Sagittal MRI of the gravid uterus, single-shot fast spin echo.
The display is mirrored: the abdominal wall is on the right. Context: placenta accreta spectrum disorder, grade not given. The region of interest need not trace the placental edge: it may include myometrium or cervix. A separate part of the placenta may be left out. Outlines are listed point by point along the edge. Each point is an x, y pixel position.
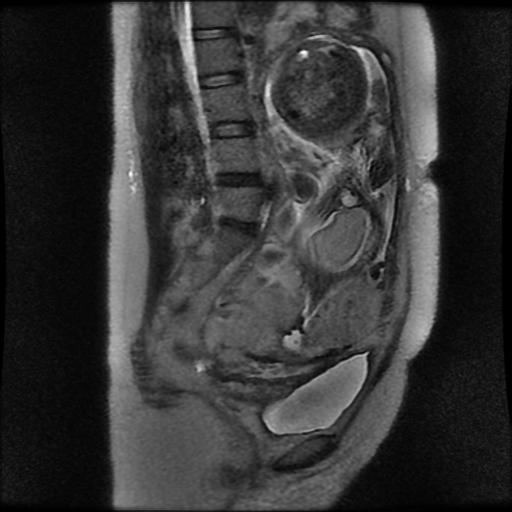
Region of interest for placenta accreta: outline 281,190 259,244 204,326 204,363 223,391 246,405 266,406 307,380 376,327 385,307 381,281 357,273 295,351 278,342 298,322 301,305 293,212.
From top to bottom the region covers roughly 40% of the picture.